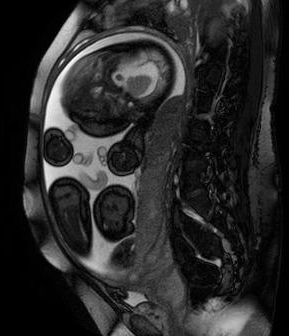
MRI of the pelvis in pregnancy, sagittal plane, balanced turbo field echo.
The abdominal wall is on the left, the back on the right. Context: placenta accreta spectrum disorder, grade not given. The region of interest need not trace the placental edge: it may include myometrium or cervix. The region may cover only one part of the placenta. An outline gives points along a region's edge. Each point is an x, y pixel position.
Position of the placental region of interest: outline 179,96 192,100 173,170 168,214 170,244 186,287 176,306 162,303 149,287 125,279 136,264 139,191 156,118 167,101.
The region spans about 60% of the picture's height.